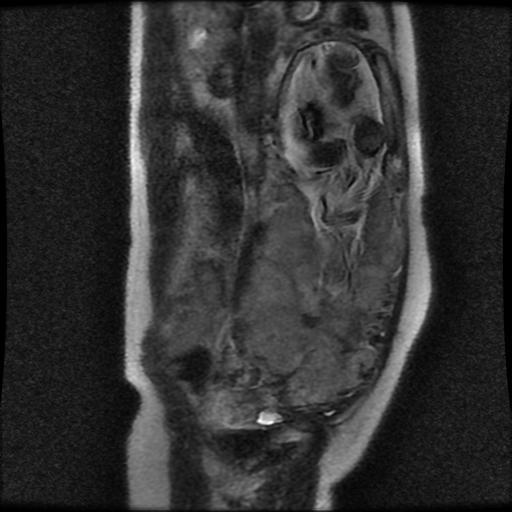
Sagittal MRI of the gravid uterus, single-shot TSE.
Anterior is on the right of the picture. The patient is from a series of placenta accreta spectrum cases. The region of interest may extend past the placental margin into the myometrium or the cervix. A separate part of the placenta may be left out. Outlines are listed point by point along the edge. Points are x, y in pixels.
Position of the placenta accreta region of interest: outline 270,122 255,252 229,334 240,378 269,387 285,411 325,408 354,392 383,338 401,259 395,192 390,169 368,204 360,251 340,292 322,291 309,198 290,177.
- The region takes up about 10% of the picture's area.
- From top to bottom the region covers roughly 55% of the picture.